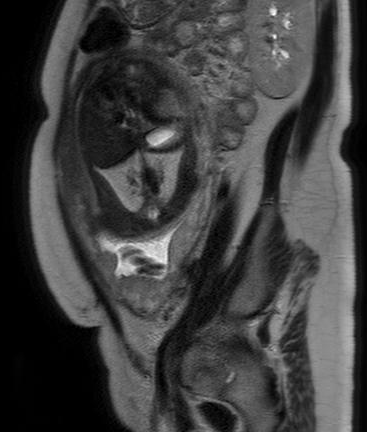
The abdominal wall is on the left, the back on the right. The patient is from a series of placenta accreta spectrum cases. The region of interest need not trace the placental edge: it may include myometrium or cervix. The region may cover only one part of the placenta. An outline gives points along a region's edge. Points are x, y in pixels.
Placental MRI, sagittal, single-shot turbo spin echo, slices from one side toward the other.
Image 1: region of interest for placenta accreta, outline (213, 182) (206, 219) (181, 270) (172, 299) (151, 314) (143, 314) (125, 305) (105, 283) (93, 263) (109, 252) (116, 258) (113, 271) (117, 276) (134, 275) (156, 281) (165, 279) (171, 267) (170, 249) (176, 232) (194, 212).
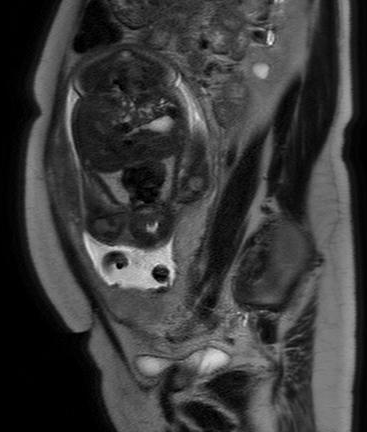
Image 2: region of interest, outline (212, 194) (191, 297) (192, 318) (172, 333) (146, 336) (103, 308) (75, 257) (70, 234) (71, 212) (76, 234) (92, 274) (110, 289) (132, 292) (141, 299) (156, 301) (160, 293) (174, 292) (181, 279) (172, 256) (175, 235) (185, 213).
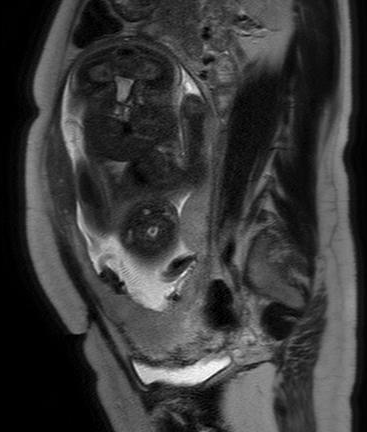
Image 3: region of interest, outline (206, 182) (214, 186) (200, 313) (212, 331) (223, 334) (221, 348) (207, 360) (187, 365) (156, 364) (137, 353) (122, 329) (103, 313) (65, 228) (66, 214) (83, 241) (86, 258) (99, 281) (148, 312) (163, 312) (181, 299) (198, 257) (198, 250) (184, 240) (183, 209) (193, 192).
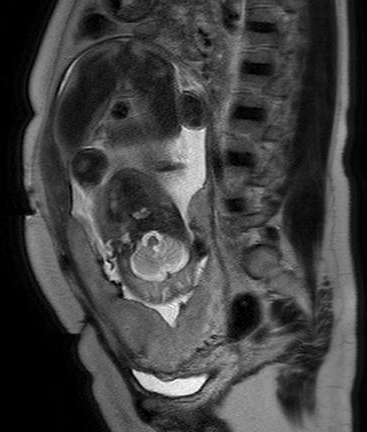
Image 4: region of interest, outline (203, 186) (212, 186) (212, 244) (223, 270) (226, 292) (219, 341) (241, 348) (237, 360) (225, 366) (199, 373) (159, 373) (145, 369) (131, 355) (82, 288) (66, 252) (65, 228) (71, 216) (102, 275) (113, 282) (120, 295) (159, 313) (173, 328) (195, 296) (210, 262) (208, 249) (189, 218) (188, 203).
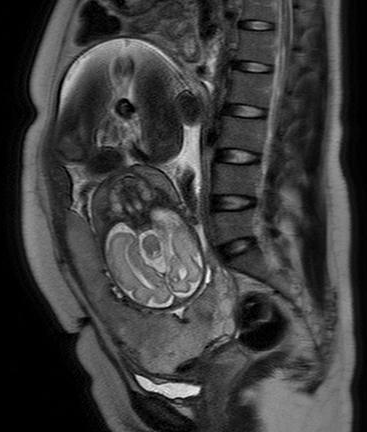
Image 5: region of interest, outline (67, 208) (90, 229) (112, 292) (135, 311) (184, 321) (184, 313) (210, 284) (216, 262) (230, 273) (236, 282) (235, 327) (226, 343) (246, 356) (235, 377) (207, 386) (159, 376) (133, 363) (71, 270) (61, 237) (61, 215).
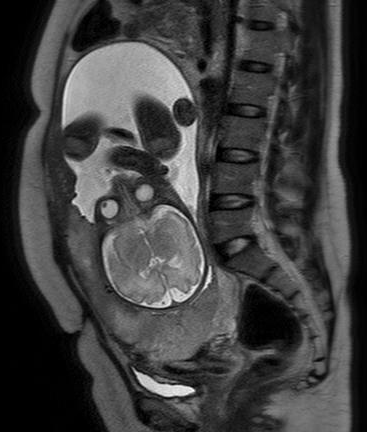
Image 6: region of interest, outline (70, 209) (76, 209) (94, 227) (99, 272) (108, 294) (133, 310) (174, 312) (189, 308) (213, 284) (215, 264) (241, 282) (242, 302) (235, 338) (245, 359) (229, 381) (210, 385) (156, 375) (142, 370) (126, 355) (93, 307) (65, 251) (62, 233).
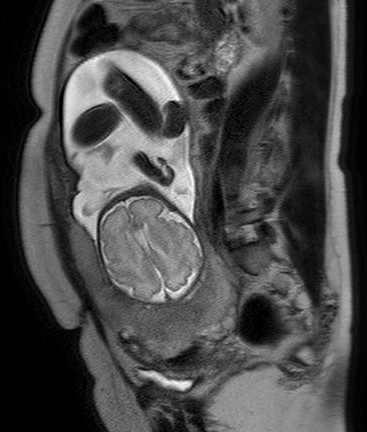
Image 7: region of interest, outline (70, 214) (89, 238) (111, 291) (154, 309) (185, 305) (200, 290) (209, 242) (231, 282) (230, 338) (240, 348) (236, 365) (218, 374) (175, 375) (141, 361) (119, 342) (67, 252) (62, 221).
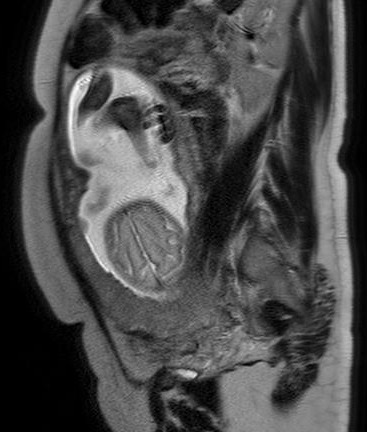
Image 8: region of interest, outline (76, 216) (81, 236) (97, 261) (133, 294) (179, 302) (189, 270) (195, 263) (222, 300) (231, 326) (220, 349) (172, 357) (146, 353) (134, 343) (96, 296) (65, 244) (68, 226).